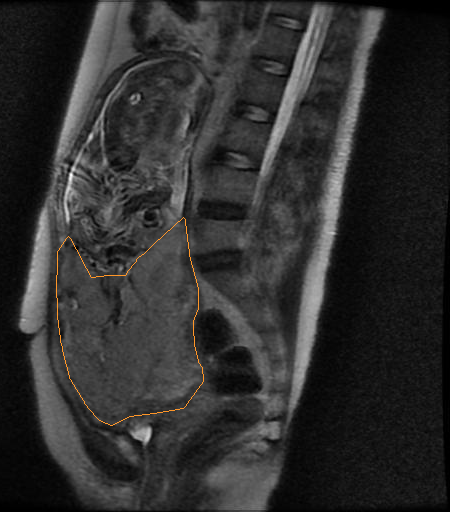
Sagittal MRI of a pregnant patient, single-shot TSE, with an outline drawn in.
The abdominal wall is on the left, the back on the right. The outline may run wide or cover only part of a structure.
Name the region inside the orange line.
The region of interest for placenta accreta. At its thickest the region measures about 60% of its long extent. It takes up about 9% of the picture's area.